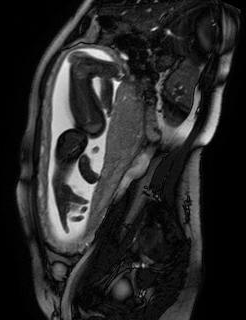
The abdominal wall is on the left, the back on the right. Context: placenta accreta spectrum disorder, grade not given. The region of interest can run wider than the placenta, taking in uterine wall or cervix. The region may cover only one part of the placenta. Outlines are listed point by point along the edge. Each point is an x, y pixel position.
MRI of the pelvis in pregnancy, sagittal plane, balanced SSFP.
Region of interest for placenta accreta: outline (128, 78) (136, 79) (140, 95) (143, 112) (141, 137) (93, 232) (84, 235) (91, 215) (94, 192) (106, 159) (108, 132) (118, 90) (121, 83).
The region spans about 50% of the picture's height. It takes up about 4% of the picture's area.